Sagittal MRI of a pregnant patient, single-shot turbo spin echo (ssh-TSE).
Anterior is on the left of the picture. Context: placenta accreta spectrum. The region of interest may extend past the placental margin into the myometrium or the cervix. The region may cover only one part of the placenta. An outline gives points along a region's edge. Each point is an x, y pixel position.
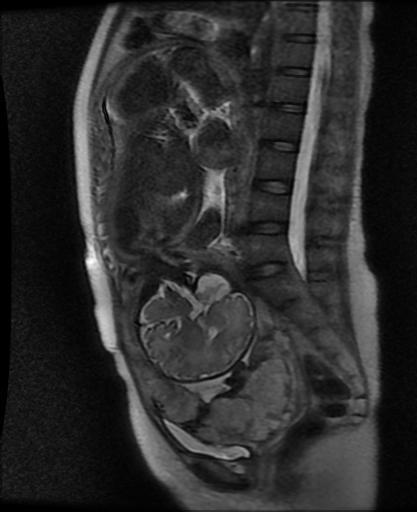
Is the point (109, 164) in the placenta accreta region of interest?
No, it is outside.
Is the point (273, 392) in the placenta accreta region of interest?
Yes, it is inside.
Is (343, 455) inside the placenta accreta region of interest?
No.
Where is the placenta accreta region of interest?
Placenta accreta region of interest: outline (121, 273) (141, 275) (133, 296) (131, 324) (142, 363) (159, 379) (189, 387) (207, 402) (244, 379) (259, 337) (256, 295) (265, 298) (288, 325) (298, 352) (306, 387) (303, 414) (274, 445) (259, 452) (237, 445) (203, 443) (169, 421) (147, 401) (123, 345) (116, 309) (116, 284).